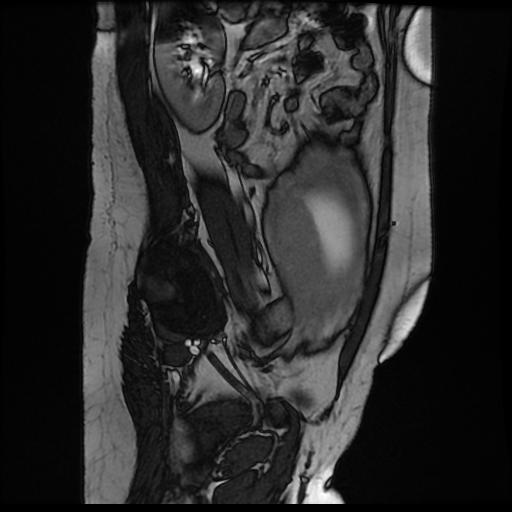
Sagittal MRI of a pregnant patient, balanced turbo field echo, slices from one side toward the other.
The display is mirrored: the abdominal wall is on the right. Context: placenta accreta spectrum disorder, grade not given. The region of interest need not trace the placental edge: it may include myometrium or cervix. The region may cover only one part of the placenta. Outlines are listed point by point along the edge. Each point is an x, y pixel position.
Image 1: region of interest for placenta accreta, outline 277,193 268,194 264,232 293,312 287,357 307,339 306,351 330,346 347,326 359,300 365,249 345,270 324,278 306,206.
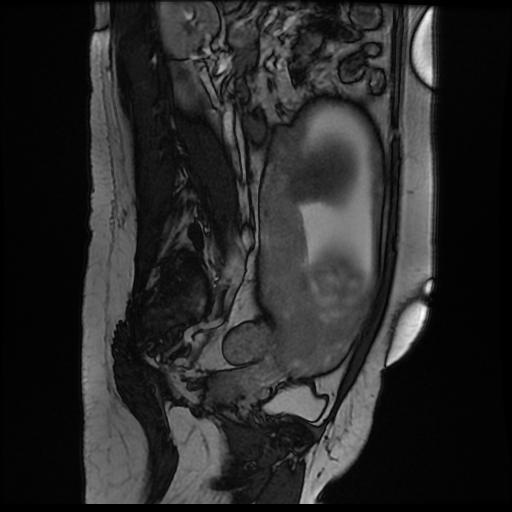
Image 2: region of interest, outline 274,186 263,187 260,196 256,294 271,316 268,352 289,376 304,378 342,360 369,314 372,288 350,313 333,322 316,318 301,217 288,194.
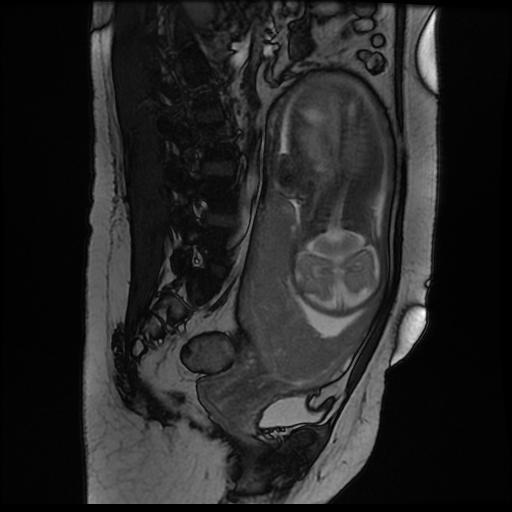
Image 3: region of interest, outline 263,188 238,288 236,317 245,341 231,367 198,380 202,406 231,433 275,396 340,377 378,310 378,300 345,333 327,340 311,331 286,291 292,204.
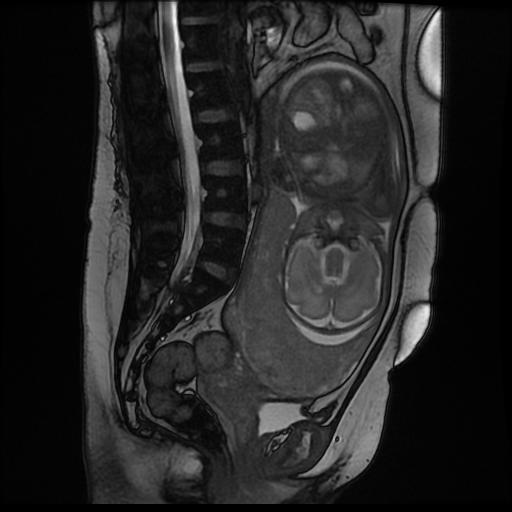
Image 4: region of interest, outline 272,189 261,189 237,285 222,312 237,349 233,366 199,374 208,404 226,418 256,399 299,400 336,389 354,373 379,329 380,320 329,347 304,338 294,326 277,290 277,270 296,213.
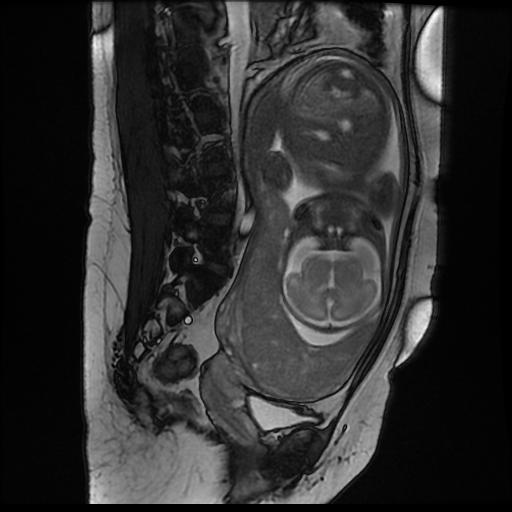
Image 5: region of interest, outline 259,193 252,193 249,242 215,328 226,360 248,389 271,400 316,399 338,391 351,375 380,315 333,344 317,348 301,340 280,305 277,266 286,209 273,194.
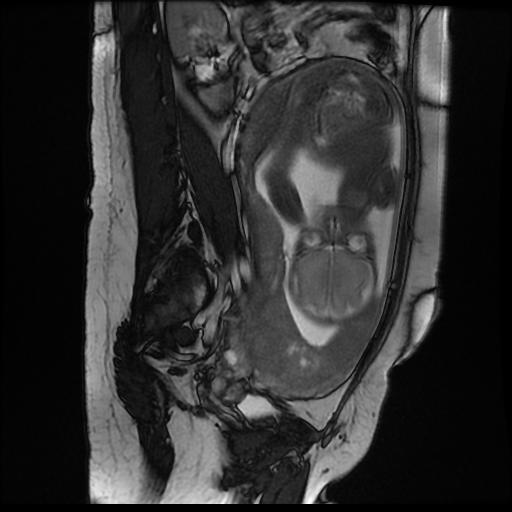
Image 6: region of interest, outline 247,180 240,188 254,259 245,289 227,311 228,363 250,384 280,399 303,401 321,396 339,386 358,365 376,327 383,298 356,321 344,324 325,348 311,347 299,334 281,289 282,231.
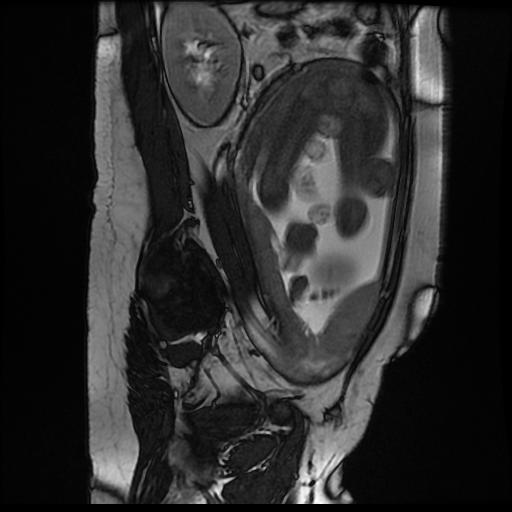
Image 7: region of interest, outline 235,177 246,237 279,340 285,377 297,385 327,377 348,362 380,286 368,285 352,293 331,312 318,334 306,340 277,273 268,245 267,222.
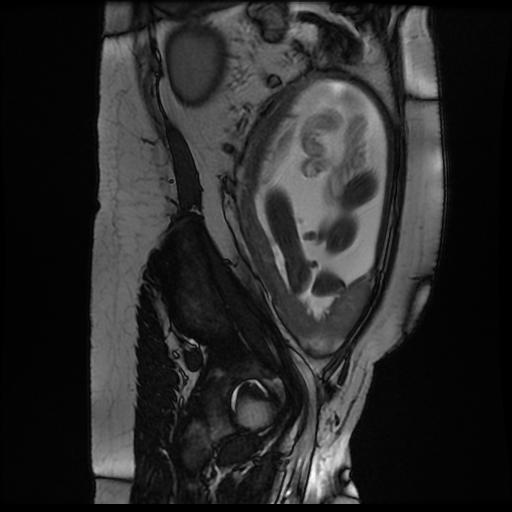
Image 8: region of interest, outline 247,196 237,198 241,227 278,315 313,355 327,355 343,345 360,320 373,292 374,272 366,273 347,287 318,322 300,303 283,294 284,285.